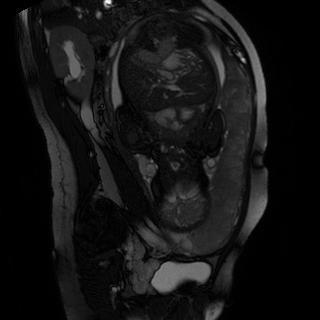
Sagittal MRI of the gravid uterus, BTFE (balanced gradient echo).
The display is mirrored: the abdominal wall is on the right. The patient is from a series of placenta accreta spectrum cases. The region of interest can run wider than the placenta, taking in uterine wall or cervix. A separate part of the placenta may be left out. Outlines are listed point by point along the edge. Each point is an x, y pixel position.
{"placental region of interest": "outline (223, 50) (227, 77) (223, 85) (222, 106) (227, 113) (229, 131) (212, 181) (209, 217) (201, 229) (190, 233) (164, 231) (176, 248) (191, 256) (217, 251) (229, 241) (237, 227) (243, 201) (252, 119) (251, 81) (244, 66)"}
The region takes up about 6% of the picture's area.